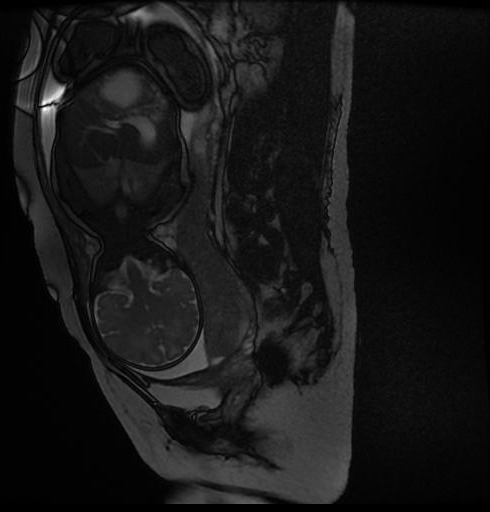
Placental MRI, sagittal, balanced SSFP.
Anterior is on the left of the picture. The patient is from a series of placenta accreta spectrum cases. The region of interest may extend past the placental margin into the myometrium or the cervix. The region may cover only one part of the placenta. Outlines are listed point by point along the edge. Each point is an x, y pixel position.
Position of the placenta accreta region of interest: outline 208,125 218,129 219,135 211,191 213,239 246,283 257,317 252,362 261,383 249,388 206,382 210,373 206,304 195,266 179,245 184,209 196,184 193,130.
The region fills about 4% of the picture. From top to bottom the region covers roughly 50% of the picture.